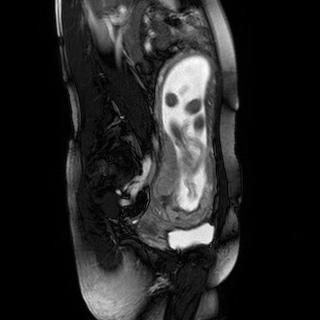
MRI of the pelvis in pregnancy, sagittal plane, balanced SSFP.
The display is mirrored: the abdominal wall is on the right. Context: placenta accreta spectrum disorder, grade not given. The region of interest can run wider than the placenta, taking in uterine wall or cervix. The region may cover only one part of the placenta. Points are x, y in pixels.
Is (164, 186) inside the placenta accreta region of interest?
Yes.
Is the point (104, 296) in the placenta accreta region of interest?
No, it is outside.